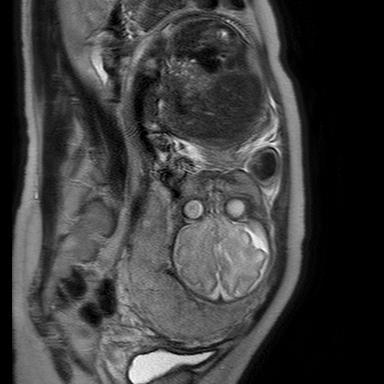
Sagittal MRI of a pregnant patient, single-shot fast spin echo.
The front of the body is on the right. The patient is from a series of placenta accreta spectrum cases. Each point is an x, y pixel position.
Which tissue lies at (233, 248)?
Fetal brain.
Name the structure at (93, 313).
Rectum or sigmoid colon.
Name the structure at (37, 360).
Subcutaneous fat.
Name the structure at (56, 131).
Paraspinal muscle.
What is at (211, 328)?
Placenta.